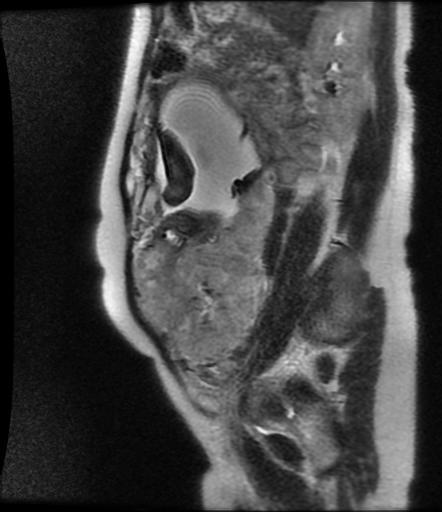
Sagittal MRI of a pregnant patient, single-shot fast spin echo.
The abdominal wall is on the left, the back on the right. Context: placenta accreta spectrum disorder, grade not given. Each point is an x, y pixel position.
Amniotic fluid: (195, 118).
Maternal bowel: (279, 135).
Paraspinal muscle: (366, 172).
Iliopsoas muscle: (289, 262).
Hip bone: (350, 283).
Placenta: (251, 286) and (188, 305).
Subcutaneous fat: (392, 400).
Gluteal muscle: (352, 437).
Hip or thigh muscle: (271, 479).